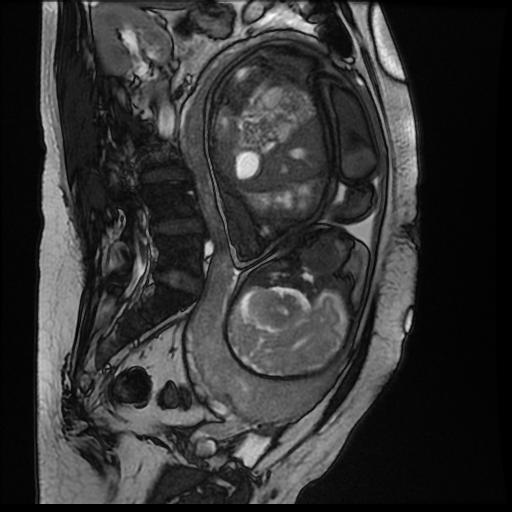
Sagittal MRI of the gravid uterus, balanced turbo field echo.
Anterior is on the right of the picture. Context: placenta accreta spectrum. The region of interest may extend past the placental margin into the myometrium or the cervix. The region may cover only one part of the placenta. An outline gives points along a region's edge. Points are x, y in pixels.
The placental region of interest fills about 5% of the picture.
Position of the placental region of interest: outline (205, 67) (197, 88) (184, 102) (181, 152) (215, 248) (184, 333) (187, 367) (202, 403) (223, 420) (232, 416) (246, 421) (293, 418) (317, 404) (339, 377) (350, 350) (322, 376) (276, 382) (244, 375) (224, 349) (219, 326) (232, 277) (199, 143).